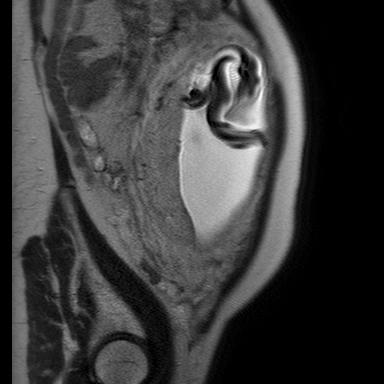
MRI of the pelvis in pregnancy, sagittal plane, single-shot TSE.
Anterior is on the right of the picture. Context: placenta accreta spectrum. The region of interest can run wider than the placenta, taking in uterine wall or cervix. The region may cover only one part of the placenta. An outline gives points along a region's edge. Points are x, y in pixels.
The placenta accreta region of interest fills about 7% of the picture.
Position of the placenta accreta region of interest: outline 188,47 157,63 136,121 131,167 136,212 147,253 174,285 192,293 195,288 192,267 194,229 177,187 177,138.